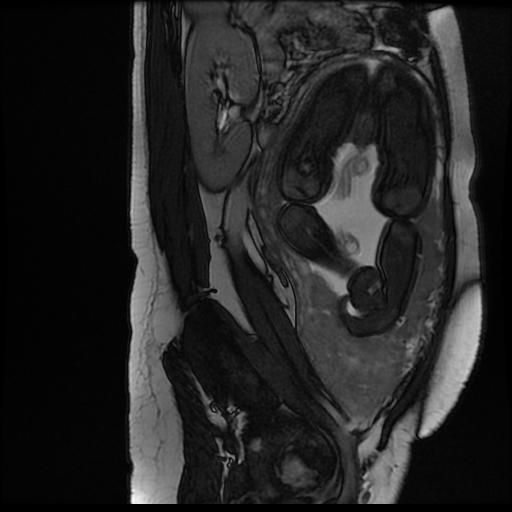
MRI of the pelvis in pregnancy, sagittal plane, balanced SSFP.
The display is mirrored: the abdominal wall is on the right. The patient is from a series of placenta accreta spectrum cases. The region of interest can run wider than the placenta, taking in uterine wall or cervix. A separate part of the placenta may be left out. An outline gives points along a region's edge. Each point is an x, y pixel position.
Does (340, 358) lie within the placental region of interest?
Yes, it is inside.
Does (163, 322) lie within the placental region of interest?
No, it lies outside the region.
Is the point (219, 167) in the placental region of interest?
No.
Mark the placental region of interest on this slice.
Placental region of interest: outline 437,189 421,212 419,285 397,332 353,338 321,277 296,277 296,331 329,390 356,420 383,406 430,331 441,279.